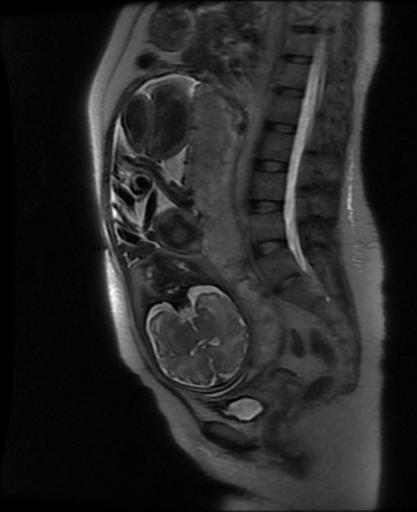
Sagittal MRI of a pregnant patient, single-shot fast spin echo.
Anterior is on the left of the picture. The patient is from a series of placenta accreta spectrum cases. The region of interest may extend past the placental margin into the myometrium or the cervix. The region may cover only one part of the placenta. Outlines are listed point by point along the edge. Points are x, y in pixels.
Placenta accreta region of interest: outline 203,82 246,111 247,133 235,160 234,196 240,229 279,319 278,352 269,364 301,378 294,396 276,406 244,390 255,348 250,314 233,283 208,253 204,224 188,182 191,125.
From top to bottom the region covers roughly 65% of the picture.